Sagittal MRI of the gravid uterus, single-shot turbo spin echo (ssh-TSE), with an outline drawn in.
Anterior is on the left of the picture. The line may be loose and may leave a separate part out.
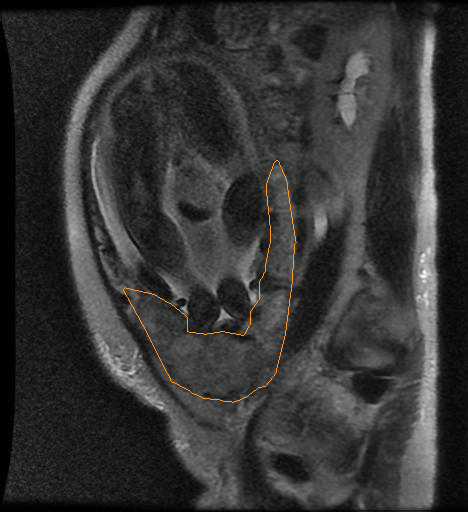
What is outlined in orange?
The placenta accreta region of interest. From top to bottom the region covers roughly 45% of the picture. It fills about 5% of the picture.